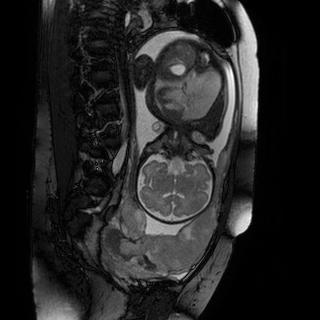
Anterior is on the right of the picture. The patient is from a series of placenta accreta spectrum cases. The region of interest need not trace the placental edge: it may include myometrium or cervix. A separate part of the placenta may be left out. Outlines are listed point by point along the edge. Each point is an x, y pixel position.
MRI of the pelvis in pregnancy, sagittal plane, BTFE (balanced gradient echo).
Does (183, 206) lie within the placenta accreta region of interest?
No, it lies outside the region.
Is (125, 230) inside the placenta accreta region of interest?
Yes, it lies within the region.
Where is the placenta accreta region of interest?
Placenta accreta region of interest: outline 224,150 218,155 215,192 207,209 176,236 145,234 145,215 136,206 128,186 116,213 101,232 101,249 108,264 120,274 138,279 192,268 204,254 217,224 227,160.